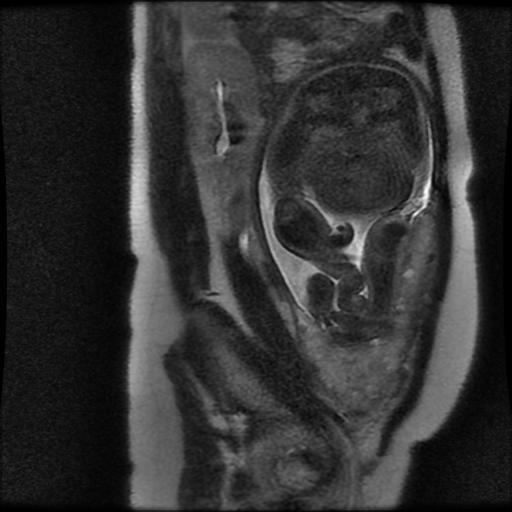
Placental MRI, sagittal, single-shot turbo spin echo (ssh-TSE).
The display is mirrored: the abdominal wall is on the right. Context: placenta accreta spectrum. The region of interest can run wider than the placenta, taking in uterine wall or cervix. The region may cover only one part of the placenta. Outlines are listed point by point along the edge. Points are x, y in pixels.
The placental region of interest fills about 4% of the picture.
Position of the placental region of interest: outline 434,206 419,219 387,330 348,346 320,331 291,297 315,375 358,411 393,394 408,374 434,283.